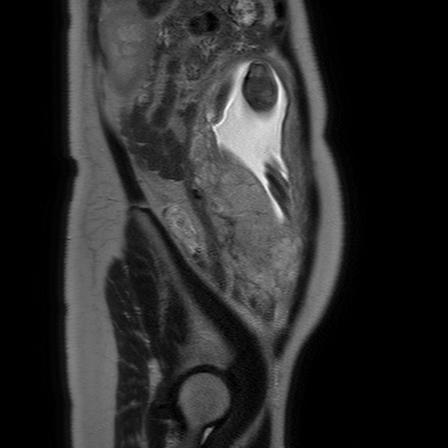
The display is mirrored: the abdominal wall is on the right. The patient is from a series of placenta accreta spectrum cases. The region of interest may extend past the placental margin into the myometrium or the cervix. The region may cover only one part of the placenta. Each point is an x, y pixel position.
Sagittal MRI of a pregnant patient.
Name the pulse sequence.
Single-shot TSE.
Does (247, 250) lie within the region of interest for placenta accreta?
Yes, it is inside.
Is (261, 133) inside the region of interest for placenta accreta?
No.